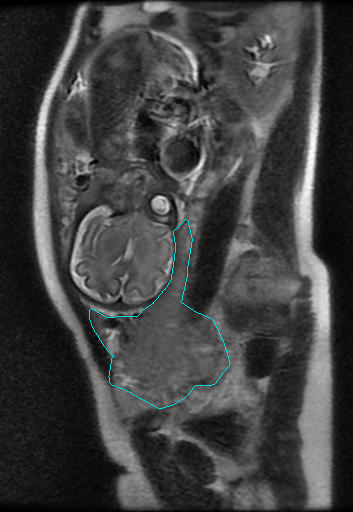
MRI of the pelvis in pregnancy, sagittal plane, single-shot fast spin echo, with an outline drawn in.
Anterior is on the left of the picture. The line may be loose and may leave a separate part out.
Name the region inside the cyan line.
The placental region of interest. It takes up about 6% of the picture's area. It spans about 35% of the picture's height.